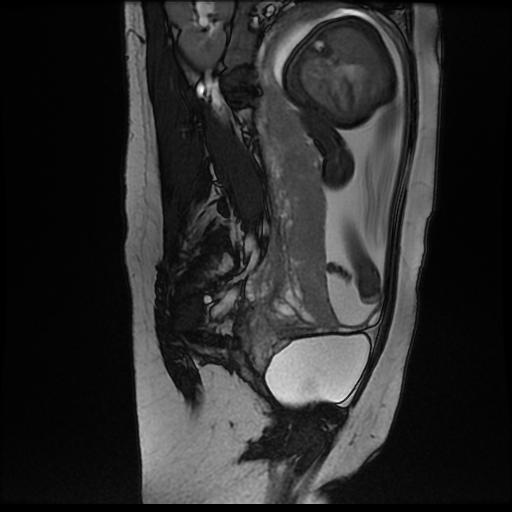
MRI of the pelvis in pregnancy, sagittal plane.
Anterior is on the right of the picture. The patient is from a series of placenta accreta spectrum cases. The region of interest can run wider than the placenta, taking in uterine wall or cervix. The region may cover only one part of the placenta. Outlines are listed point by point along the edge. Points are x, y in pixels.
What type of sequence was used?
Balanced SSFP.
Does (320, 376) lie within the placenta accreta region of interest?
No, it is outside.
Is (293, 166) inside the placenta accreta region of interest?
Yes, it lies within the region.
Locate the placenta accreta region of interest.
Placenta accreta region of interest: outline (273, 92) (261, 96) (254, 117) (282, 252) (267, 315) (279, 338) (336, 333) (325, 283) (326, 201) (319, 170) (292, 107).